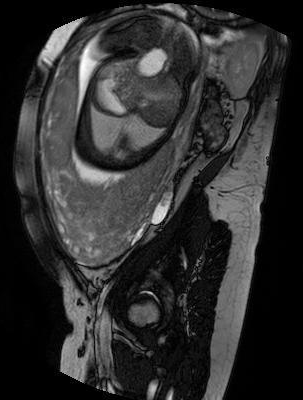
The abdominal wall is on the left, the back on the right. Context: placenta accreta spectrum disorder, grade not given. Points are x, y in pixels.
Sagittal MRI of a pregnant patient, balanced SSFP.
Fetal limb: (138, 34).
Maternal bowel: (237, 107).
Placenta: (135, 202).
Iliopsoas muscle: (135, 271).
Subcutaneous fat: (228, 296).